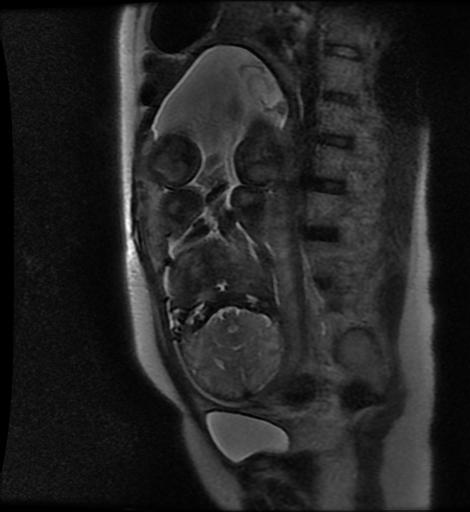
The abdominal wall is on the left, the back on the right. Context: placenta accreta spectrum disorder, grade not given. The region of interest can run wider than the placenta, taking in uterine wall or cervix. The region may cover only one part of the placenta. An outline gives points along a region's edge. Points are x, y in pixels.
Sagittal MRI of the gravid uterus, single-shot TSE.
Position of the placental region of interest: outline 294,118 293,222 304,300 304,357 300,370 293,377 264,394 282,371 289,342 278,266 266,242 265,222 270,197 287,173 282,139 287,125.
- From top to bottom the region covers roughly 55% of the picture.